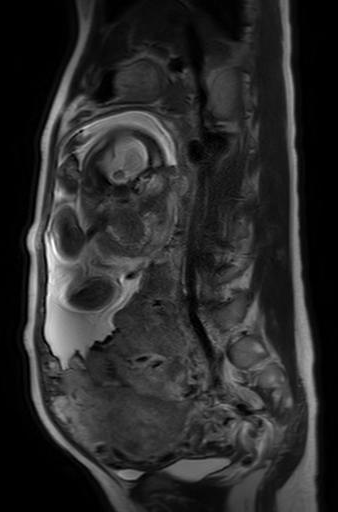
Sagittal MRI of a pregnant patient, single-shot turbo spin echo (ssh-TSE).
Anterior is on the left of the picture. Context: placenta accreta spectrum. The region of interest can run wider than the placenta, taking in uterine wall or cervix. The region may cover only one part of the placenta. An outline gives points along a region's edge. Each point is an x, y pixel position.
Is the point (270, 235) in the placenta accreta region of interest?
No.
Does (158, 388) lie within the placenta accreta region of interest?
Yes, it lies within the region.
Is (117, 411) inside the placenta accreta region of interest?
Yes.
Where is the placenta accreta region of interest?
Placenta accreta region of interest: outline 177,255 194,337 232,416 225,444 211,456 178,458 162,468 111,468 59,430 44,356 47,348 59,370 74,354 84,363 117,334 113,314 138,290 149,265.